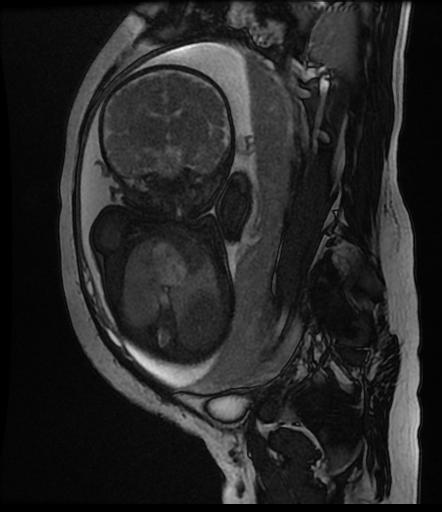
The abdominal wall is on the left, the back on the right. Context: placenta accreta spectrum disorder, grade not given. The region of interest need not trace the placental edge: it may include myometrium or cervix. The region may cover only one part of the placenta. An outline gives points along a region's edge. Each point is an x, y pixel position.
Sagittal MRI of the gravid uterus.
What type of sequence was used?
BTFE (balanced gradient echo).
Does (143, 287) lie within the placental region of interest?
No, it lies outside the region.
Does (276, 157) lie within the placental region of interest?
Yes.
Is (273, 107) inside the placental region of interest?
Yes, it is inside.
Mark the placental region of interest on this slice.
Placental region of interest: outline (252, 50) (268, 57) (284, 76) (298, 102) (300, 127) (299, 177) (281, 231) (272, 278) (273, 304) (266, 313) (267, 370) (258, 380) (205, 396) (175, 392) (203, 378) (225, 347) (235, 325) (237, 270) (246, 251) (260, 239) (261, 190) (245, 56).